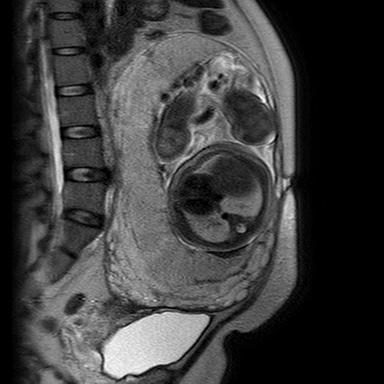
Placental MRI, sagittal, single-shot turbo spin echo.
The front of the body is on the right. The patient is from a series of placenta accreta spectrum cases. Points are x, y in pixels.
Maternal vertebral body: (66, 34), (69, 70) and (80, 110).
Fetal brain: (200, 195).
Placenta: (206, 270).